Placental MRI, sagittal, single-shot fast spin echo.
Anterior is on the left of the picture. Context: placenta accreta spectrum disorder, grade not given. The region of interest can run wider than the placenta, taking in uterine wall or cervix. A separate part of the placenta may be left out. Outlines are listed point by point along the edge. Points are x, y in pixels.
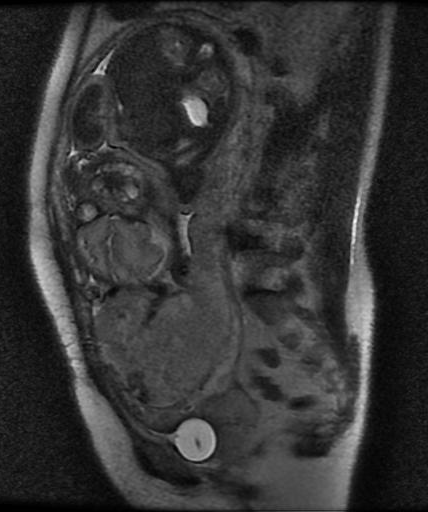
{"placenta accreta region of interest": "outline 212,173 238,298 232,374 250,397 250,429 229,442 201,415 162,433 140,423 114,394 92,329 109,294 125,286 151,287 162,299 188,289 194,279 194,213"}
From top to bottom the region covers roughly 55% of the picture.